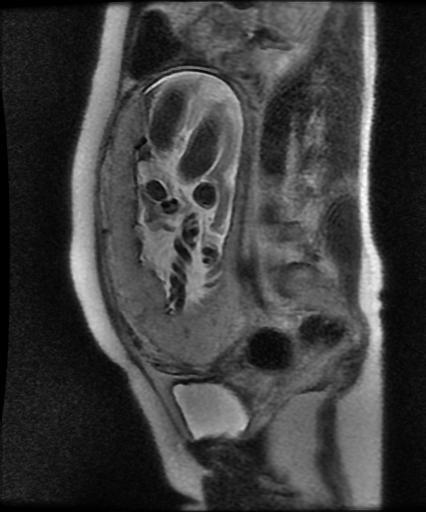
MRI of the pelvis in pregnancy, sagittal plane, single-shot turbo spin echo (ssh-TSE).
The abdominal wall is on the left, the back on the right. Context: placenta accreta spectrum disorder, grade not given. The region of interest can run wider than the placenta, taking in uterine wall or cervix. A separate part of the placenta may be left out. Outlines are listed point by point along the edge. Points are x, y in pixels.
The region of interest for placenta accreta spans about 55% of the picture's height.
Position of the region of interest for placenta accreta: outline (138, 101) (138, 134) (131, 154) (135, 234) (141, 260) (161, 285) (162, 306) (179, 317) (216, 289) (237, 211) (245, 317) (235, 340) (200, 373) (164, 371) (137, 347) (107, 271) (103, 174) (113, 144).